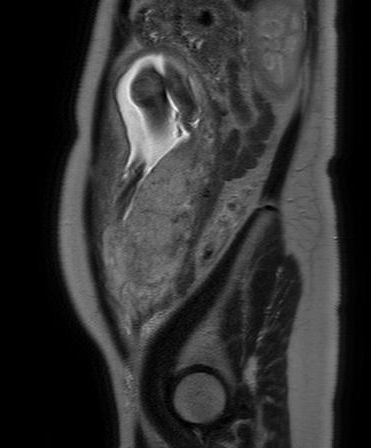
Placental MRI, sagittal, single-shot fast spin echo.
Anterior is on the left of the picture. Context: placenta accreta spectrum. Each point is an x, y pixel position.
Position of the maternal bowel: (245, 143).
Position of the placenta: (189, 218).
Position of the subcutaneous fat: (302, 224).
Position of the gluteal muscle: (281, 313) and (272, 372).
Position of the hip bone: (201, 350) and (240, 404).